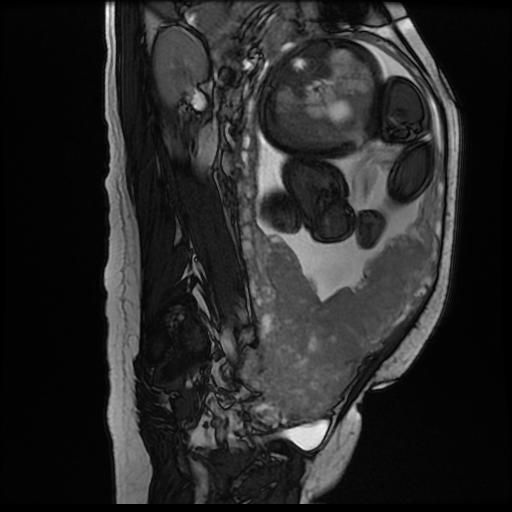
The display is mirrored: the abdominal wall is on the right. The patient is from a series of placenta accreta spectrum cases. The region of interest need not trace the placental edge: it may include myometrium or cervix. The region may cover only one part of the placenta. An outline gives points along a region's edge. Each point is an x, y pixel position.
Sagittal MRI of a pregnant patient, balanced SSFP.
Position of the placental region of interest: outline 422,218 407,237 366,263 355,293 344,287 322,303 280,238 262,237 244,222 257,337 243,353 240,373 258,393 250,400 256,421 289,427 332,413 365,355 402,325 434,280 438,239.
- The region takes up about 9% of the picture's area.
- From top to bottom the region covers roughly 40% of the picture.